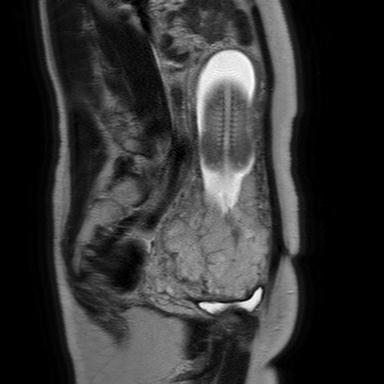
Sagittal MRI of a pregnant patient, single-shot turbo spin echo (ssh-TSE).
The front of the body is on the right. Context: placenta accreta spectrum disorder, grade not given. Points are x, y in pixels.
Iliopsoas muscle: (135, 77).
Fetal trunk: (244, 119).
Paraspinal muscle: (87, 156).
Rectum or sigmoid colon: (121, 265).
Pubic bone: (221, 325).
Gluteal muscle: (155, 346).